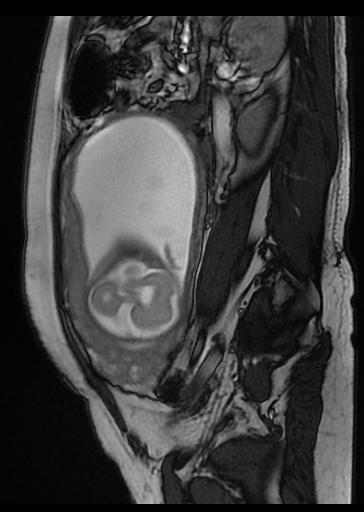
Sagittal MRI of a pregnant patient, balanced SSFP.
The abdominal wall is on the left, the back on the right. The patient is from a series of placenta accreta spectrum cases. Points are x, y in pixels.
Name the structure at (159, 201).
Amniotic fluid.
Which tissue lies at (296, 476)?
Gluteal muscle.
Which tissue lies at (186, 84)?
Maternal bowel.
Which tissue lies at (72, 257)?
Placenta.
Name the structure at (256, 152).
Maternal kidney.